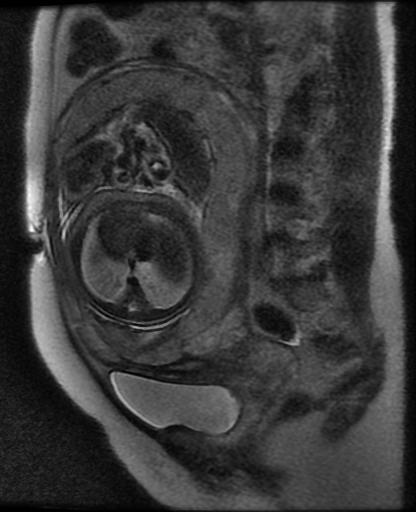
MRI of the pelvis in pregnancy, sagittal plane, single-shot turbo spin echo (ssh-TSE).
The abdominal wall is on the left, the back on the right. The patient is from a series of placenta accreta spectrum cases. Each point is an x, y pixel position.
Paraspinal muscle: (353, 58) and (350, 218).
Maternal bladder: (161, 400).
Subcutaneous fat: (370, 443).
Pubic bone: (183, 445).